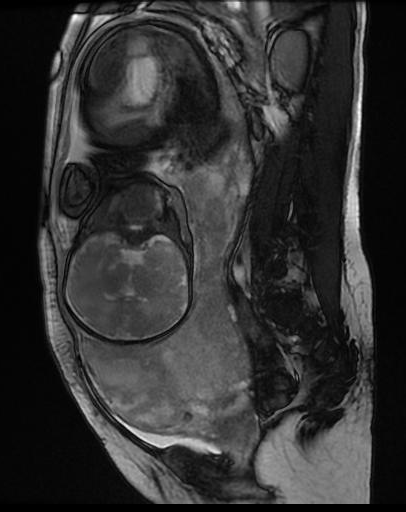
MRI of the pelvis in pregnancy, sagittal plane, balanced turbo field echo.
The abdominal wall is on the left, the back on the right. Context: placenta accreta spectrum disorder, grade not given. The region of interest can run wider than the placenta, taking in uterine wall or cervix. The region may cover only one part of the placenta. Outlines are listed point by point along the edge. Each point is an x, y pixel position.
Placental region of interest: outline 235,156 255,168 224,280 243,344 256,429 248,442 234,445 159,435 128,422 94,391 75,332 111,349 144,352 188,324 202,273 201,245 187,194 172,170 215,167.
Measurements: The region spans about 55% of the picture's height.